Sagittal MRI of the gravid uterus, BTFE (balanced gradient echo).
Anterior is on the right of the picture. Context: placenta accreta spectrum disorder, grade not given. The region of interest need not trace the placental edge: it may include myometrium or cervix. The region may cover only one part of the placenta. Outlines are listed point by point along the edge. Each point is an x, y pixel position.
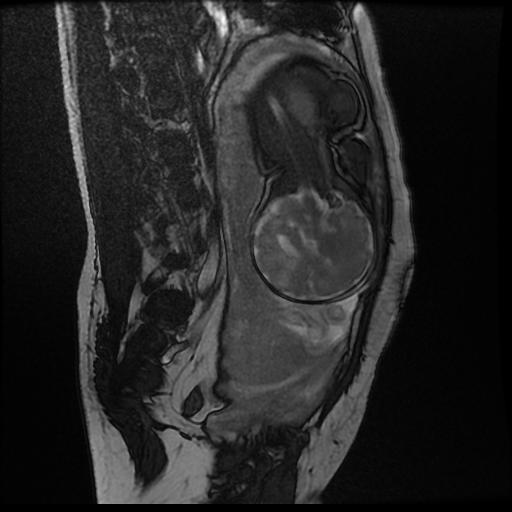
The region of interest for placenta accreta fills about 7% of the picture.
Position of the region of interest for placenta accreta: outline (233, 102) (218, 113) (215, 133) (217, 188) (229, 272) (219, 340) (223, 375) (215, 386) (229, 401) (224, 410) (207, 417) (205, 424) (217, 441) (235, 438) (248, 428) (256, 432) (270, 420) (308, 419) (338, 379) (348, 355) (348, 335) (343, 334) (324, 353) (316, 357) (306, 354) (296, 337) (277, 322) (274, 306) (250, 272) (244, 240) (260, 182) (251, 161) (243, 112).